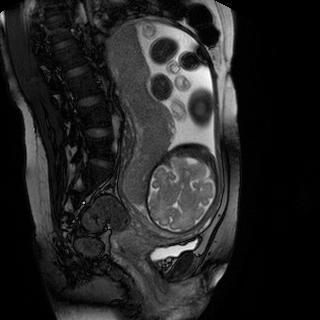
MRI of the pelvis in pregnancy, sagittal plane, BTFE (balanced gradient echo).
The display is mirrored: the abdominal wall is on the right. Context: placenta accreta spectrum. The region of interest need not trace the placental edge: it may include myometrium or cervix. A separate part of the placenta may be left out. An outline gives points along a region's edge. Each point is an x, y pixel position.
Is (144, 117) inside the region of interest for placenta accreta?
Yes.
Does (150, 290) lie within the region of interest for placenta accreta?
No, it lies outside the region.
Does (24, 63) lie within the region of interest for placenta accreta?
No, it is outside.
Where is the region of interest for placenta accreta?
Region of interest for placenta accreta: outline 128,22 113,32 106,46 122,121 117,192 123,202 141,207 148,172 169,141 174,125 169,110 145,91 148,70.